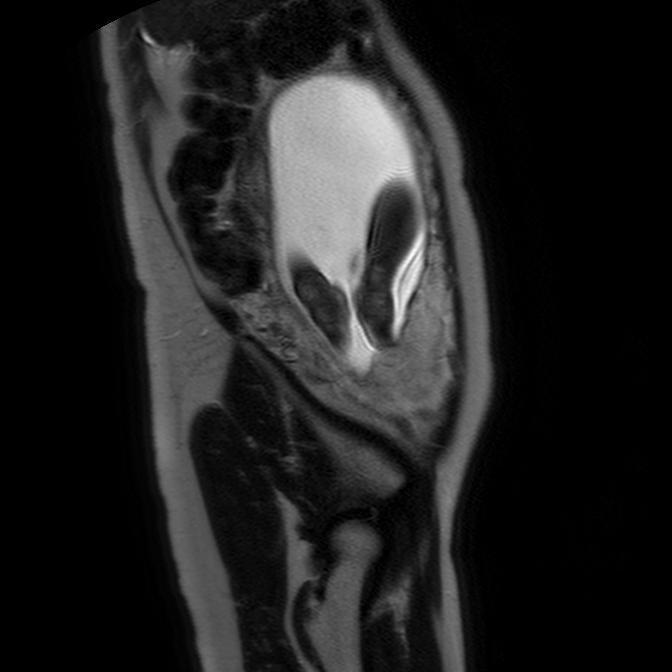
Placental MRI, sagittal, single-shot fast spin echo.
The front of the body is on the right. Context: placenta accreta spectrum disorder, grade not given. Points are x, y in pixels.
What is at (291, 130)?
Amniotic fluid.
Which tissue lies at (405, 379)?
Placenta.
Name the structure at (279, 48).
Maternal bowel.